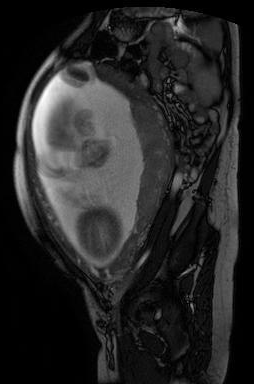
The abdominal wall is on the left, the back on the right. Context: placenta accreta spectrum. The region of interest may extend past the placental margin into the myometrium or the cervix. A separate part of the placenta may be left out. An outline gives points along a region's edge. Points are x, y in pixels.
Sagittal MRI of a pregnant patient, balanced SSFP.
{"region of interest for placenta accreta": "outline 146,97 156,98 167,117 174,139 173,168 166,192 139,247 117,275 98,280 89,272 100,271 112,263 136,228 145,158 130,104 134,98"}
The region is at most about 20% as thick as it is long.